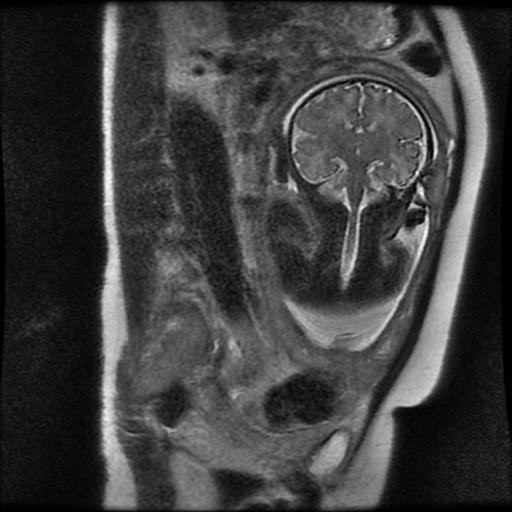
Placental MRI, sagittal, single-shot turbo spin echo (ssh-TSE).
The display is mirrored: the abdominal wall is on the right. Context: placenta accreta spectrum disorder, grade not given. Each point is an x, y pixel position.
Iliopsoas muscle: (197, 146) and (221, 260).
Hip bone: (164, 363).
Maternal bowel: (309, 399).
Subcutaneous fat: (363, 477).